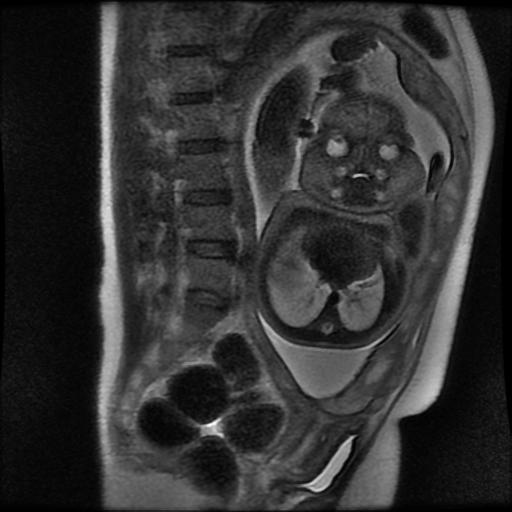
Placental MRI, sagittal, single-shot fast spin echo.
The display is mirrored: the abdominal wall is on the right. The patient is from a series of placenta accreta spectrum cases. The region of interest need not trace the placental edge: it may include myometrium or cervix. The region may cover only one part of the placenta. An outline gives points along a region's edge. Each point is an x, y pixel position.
The region of interest for placenta accreta takes up about 5% of the picture's area. It spans about 85% of the picture's height.
Region of interest for placenta accreta: outline 406,45 399,54 399,75 409,95 441,119 451,141 451,166 438,204 436,245 415,281 395,334 375,349 346,391 330,397 283,392 290,426 275,453 277,471 289,478 312,478 335,447 374,416 397,384 465,193 468,149 457,111 436,74.